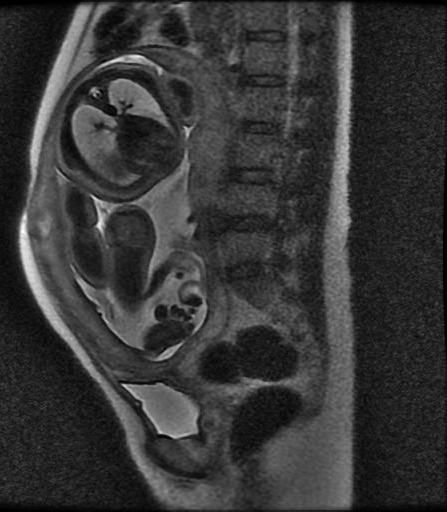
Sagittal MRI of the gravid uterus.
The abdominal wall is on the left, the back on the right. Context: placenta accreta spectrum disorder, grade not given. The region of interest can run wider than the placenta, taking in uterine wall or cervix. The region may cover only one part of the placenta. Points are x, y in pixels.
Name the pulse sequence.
Single-shot turbo spin echo.
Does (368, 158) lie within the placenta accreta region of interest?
No.
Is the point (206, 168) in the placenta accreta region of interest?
Yes.
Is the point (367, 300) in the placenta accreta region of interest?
No, it is outside.